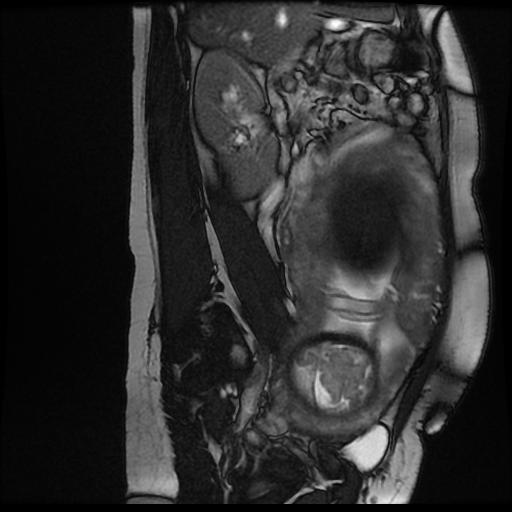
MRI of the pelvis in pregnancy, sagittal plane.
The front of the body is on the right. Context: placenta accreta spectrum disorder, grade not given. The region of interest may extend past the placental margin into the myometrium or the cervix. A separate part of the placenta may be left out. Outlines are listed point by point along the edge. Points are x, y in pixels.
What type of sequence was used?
Balanced steady-state free precession.
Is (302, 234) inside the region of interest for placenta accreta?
Yes, it lies within the region.
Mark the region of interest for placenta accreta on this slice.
Region of interest for placenta accreta: outline 399,136 383,137 382,153 385,164 398,174 412,196 412,205 392,282 381,349 381,393 365,414 336,419 312,415 293,404 283,389 288,355 319,324 330,255 334,172 326,173 289,213 280,232 277,258 288,279 293,311 272,400 285,422 300,434 350,435 374,427 408,381 423,337 441,313 441,216 435,187 418,151.